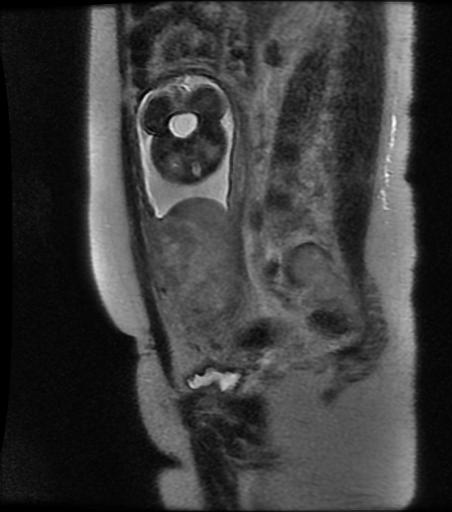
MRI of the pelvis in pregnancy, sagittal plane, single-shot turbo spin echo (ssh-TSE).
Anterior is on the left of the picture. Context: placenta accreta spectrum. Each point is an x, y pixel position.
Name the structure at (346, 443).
Gluteal muscle.
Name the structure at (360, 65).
Paraspinal muscle.
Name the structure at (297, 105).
Iliopsoas muscle.
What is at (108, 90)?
Subcutaneous fat.
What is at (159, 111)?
Fetal brain.